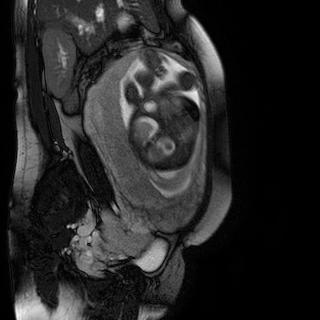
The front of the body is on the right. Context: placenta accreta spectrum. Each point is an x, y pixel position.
Placental MRI, sagittal, balanced turbo field echo.
Maternal bowel: (134, 33).
Maternal kidney: (55, 33) and (58, 81).
Paraspinal muscle: (34, 57).
Fetal trunk: (169, 126).
Placenta: (156, 215).
Maternal bladder: (152, 259).